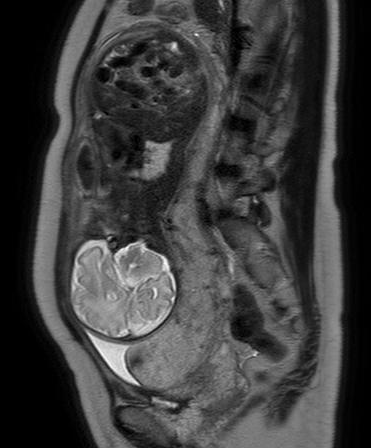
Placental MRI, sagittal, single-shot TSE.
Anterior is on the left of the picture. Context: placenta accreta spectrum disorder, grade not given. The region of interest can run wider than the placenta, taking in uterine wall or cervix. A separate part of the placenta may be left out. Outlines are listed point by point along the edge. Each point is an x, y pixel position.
Position of the placental region of interest: outline (215, 97) (220, 100) (222, 113) (201, 204) (226, 261) (229, 319) (223, 343) (206, 361) (181, 383) (161, 391) (139, 383) (129, 372) (127, 356) (134, 347) (156, 338) (174, 321) (184, 297) (182, 268) (169, 239) (166, 215) (184, 182) (190, 146).
From top to bottom the region covers roughly 65% of the picture.